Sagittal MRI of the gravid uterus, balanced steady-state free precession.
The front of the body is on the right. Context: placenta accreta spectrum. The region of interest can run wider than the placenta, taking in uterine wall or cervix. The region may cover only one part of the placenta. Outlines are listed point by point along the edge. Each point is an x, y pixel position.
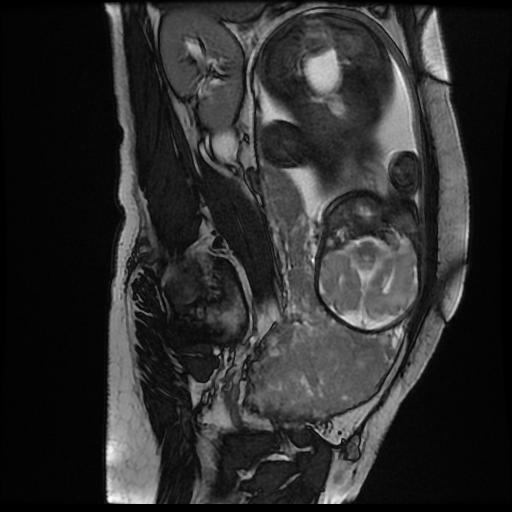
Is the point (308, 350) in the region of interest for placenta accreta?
Yes, it lies within the region.
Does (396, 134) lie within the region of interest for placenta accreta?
No.
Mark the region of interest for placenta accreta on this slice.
Region of interest for placenta accreta: outline 263,168 289,306 255,369 250,384 252,400 266,413 294,422 324,420 366,402 377,390 393,354 376,338 351,334 323,314 313,290 308,234 296,195 285,178.